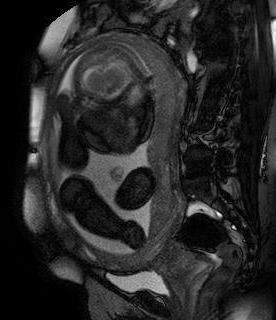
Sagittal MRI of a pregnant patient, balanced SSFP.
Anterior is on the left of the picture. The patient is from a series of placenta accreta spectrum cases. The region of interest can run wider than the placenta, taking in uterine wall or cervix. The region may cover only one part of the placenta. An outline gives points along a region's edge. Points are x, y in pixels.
At its thickest the placenta accreta region of interest measures about 15% of its long extent.
{"placenta accreta region of interest": "outline 116,29 136,30 161,43 188,77 182,133 176,142 180,189 187,200 173,241 203,256 192,277 179,283 154,271 148,263 152,204 158,189 158,176 149,155 157,122 154,76 132,46 106,39"}